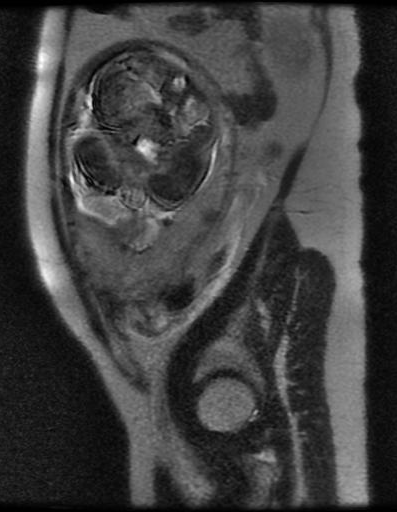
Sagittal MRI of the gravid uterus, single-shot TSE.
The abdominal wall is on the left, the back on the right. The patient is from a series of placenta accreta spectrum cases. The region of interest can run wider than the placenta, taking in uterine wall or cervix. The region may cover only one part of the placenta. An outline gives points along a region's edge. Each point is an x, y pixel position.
Placental region of interest: outline (227, 154) (229, 193) (217, 229) (177, 271) (162, 312) (136, 326) (103, 309) (69, 241) (62, 177) (82, 215) (105, 221) (120, 240) (138, 249) (148, 245) (165, 220) (195, 197).
From top to bottom the region covers roughly 35% of the picture. It takes up about 6% of the picture's area.